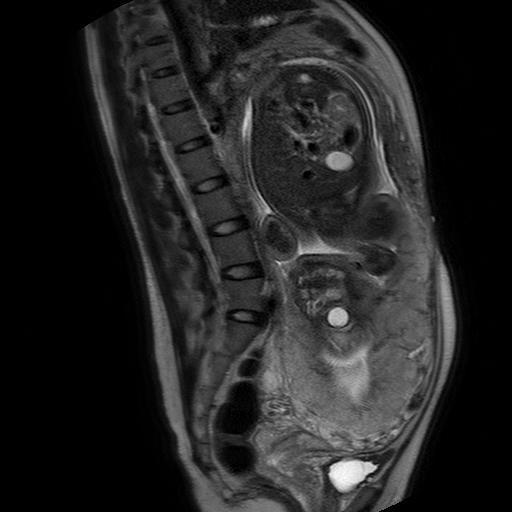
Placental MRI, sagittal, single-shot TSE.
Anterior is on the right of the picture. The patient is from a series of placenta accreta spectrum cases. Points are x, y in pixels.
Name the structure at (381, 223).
Fetal limb.
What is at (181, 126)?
Maternal vertebral body.
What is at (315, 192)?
Fetal trunk.
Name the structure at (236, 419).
Rectum or sigmoid colon.